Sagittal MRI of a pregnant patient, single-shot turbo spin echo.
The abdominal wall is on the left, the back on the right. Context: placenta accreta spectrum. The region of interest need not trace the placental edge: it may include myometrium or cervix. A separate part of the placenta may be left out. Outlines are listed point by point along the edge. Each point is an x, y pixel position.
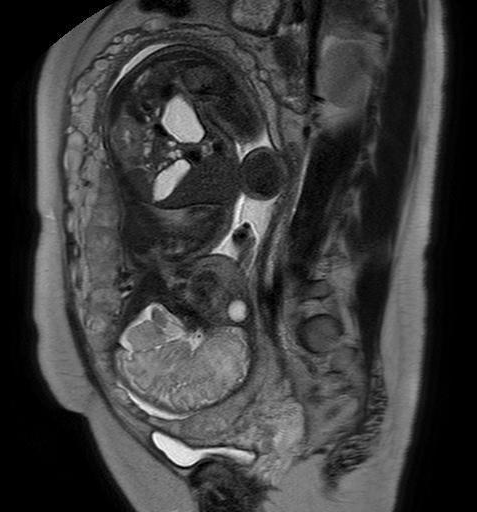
The placenta accreta region of interest takes up about 4% of the picture's area.
Position of the placenta accreta region of interest: outline (101, 144) (115, 205) (113, 263) (118, 293) (104, 337) (107, 364) (118, 390) (145, 412) (160, 419) (193, 417) (232, 400) (248, 384) (258, 364) (251, 276) (262, 251) (255, 300) (276, 355) (274, 380) (260, 406) (213, 443) (189, 445) (125, 407) (102, 378) (84, 340) (77, 294) (80, 234) (91, 188) (91, 161).